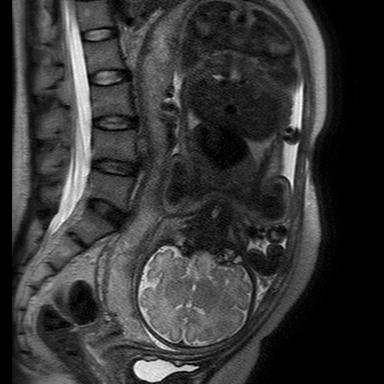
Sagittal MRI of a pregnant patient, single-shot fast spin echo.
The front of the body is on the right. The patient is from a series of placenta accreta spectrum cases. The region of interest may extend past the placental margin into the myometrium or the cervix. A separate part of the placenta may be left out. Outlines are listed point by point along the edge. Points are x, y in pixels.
Position of the region of interest for placenta accreta: outline 175,8 166,12 141,51 135,83 148,158 129,218 98,261 96,287 104,315 97,324 82,327 73,339 78,353 103,370 126,355 147,355 156,348 141,332 129,285 136,254 159,217 157,176 169,150 168,62.
The region is at most about 10% as thick as it is long. From top to bottom the region covers roughly 95% of the picture.